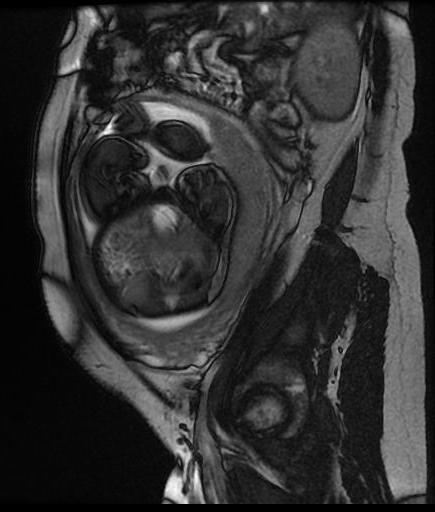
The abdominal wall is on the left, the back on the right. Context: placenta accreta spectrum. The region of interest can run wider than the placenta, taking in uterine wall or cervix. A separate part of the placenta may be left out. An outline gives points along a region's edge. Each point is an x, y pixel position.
MRI of the pelvis in pregnancy, sagittal plane, balanced turbo field echo.
Position of the placental region of interest: outline 223,107 241,117 257,134 261,154 278,179 284,181 277,220 266,255 239,312 210,358 199,366 155,367 139,362 123,351 101,320 106,314 159,334 176,333 212,312 227,290 244,205 240,188 217,144 210,122 214,111.
- The region is at most about 15% as thick as it is long.